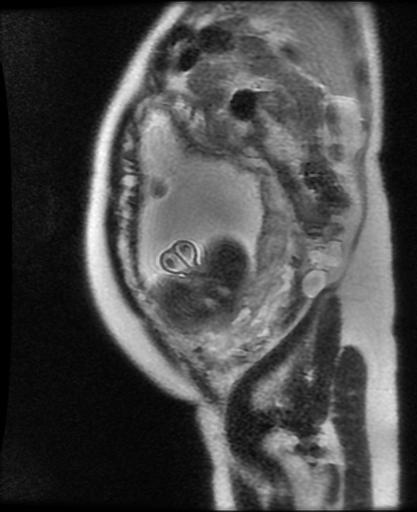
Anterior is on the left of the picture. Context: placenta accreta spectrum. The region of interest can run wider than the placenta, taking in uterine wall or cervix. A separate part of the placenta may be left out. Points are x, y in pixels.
Sagittal MRI of a pregnant patient, single-shot turbo spin echo (ssh-TSE).
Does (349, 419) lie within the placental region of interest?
No, it lies outside the region.
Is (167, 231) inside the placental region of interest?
No.
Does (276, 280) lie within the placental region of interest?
Yes, it is inside.